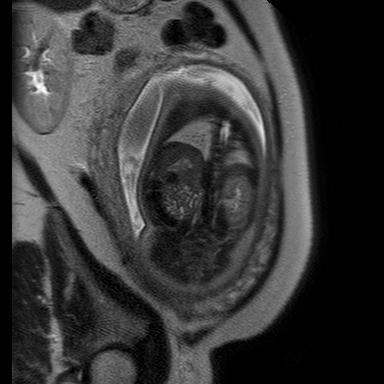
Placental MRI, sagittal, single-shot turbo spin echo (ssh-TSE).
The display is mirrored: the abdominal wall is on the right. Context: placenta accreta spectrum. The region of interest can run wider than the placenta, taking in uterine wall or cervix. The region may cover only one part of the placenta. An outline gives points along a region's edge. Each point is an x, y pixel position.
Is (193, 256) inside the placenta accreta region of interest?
No, it is outside.
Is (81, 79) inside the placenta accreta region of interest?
No, it lies outside the region.
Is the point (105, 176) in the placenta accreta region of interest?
Yes.
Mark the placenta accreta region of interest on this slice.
Placenta accreta region of interest: outline 178,55 149,56 108,83 89,143 92,176 124,260 132,277 137,278 141,275 133,254 131,229 115,168 117,137 140,87 158,73 184,61.